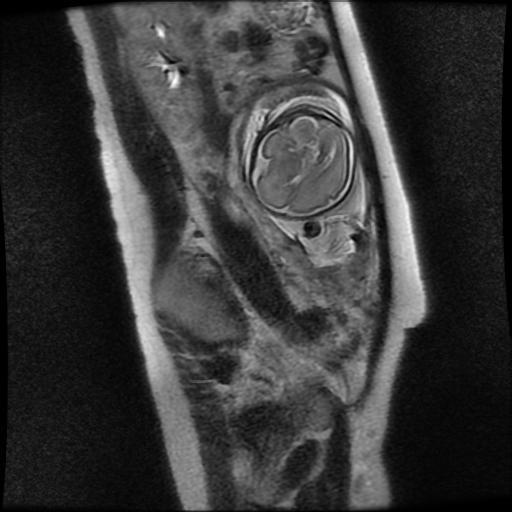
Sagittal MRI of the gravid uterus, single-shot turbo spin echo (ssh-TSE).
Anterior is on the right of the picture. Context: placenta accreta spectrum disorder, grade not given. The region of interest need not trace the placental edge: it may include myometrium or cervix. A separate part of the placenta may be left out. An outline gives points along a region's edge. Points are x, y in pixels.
From top to bottom the region of interest for placenta accreta covers roughly 30% of the picture. It fills about 3% of the picture.
Position of the region of interest for placenta accreta: outline 236,185 262,240 283,271 295,308 317,304 341,307 344,322 362,328 374,297 377,241 373,217 355,248 341,261 320,263 310,259.